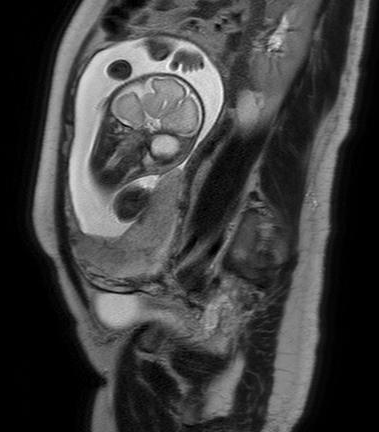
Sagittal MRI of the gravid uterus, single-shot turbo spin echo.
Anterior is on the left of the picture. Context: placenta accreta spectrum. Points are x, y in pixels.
Paraspinal muscle: (310, 92).
Iliopsoas muscle: (225, 181).
Amniotic fluid: (87, 205).
Myometrium: (129, 283).
Maternal bladder: (116, 310).
Gluteal muscle: (251, 397).
Hip or thigh muscle: (154, 398).